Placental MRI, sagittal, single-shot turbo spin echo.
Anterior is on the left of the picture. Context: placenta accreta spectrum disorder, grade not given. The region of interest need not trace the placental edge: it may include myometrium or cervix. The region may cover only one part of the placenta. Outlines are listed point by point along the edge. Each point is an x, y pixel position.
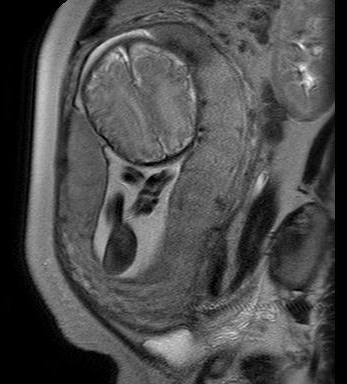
Position of the region of interest for placenta accreta: outline 171,27 203,37 241,75 254,99 254,151 250,180 217,239 190,311 181,322 155,325 136,323 100,306 68,267 58,211 59,177 69,116 76,110 107,164 95,217 95,265 116,281 148,271 167,237 176,182 209,123 207,83 196,58 190,50 154,34.
The region fills about 17% of the picture. From top to bottom the region covers roughly 80% of the picture.